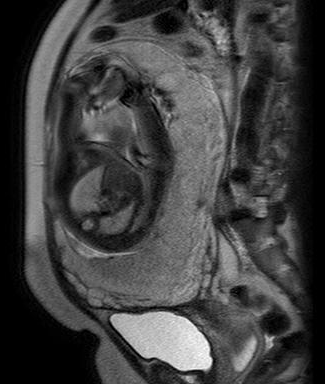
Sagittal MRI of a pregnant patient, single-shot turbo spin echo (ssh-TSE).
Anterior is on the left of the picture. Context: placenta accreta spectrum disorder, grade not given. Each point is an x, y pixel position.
{"placenta": "(160, 261) and (117, 269)", "subcutaneous fat": "(47, 280)"}